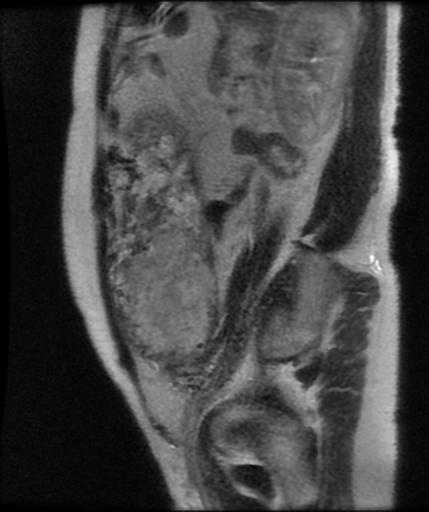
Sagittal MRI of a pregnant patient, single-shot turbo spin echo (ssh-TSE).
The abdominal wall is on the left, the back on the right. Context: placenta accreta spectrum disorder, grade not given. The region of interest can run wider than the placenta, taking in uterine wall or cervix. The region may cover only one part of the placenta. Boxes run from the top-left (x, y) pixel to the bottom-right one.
Measurements: The region of interest for placenta accreta spans about 40% of the picture's height.
Region of interest for placenta accreta: box (112, 175) to (213, 369).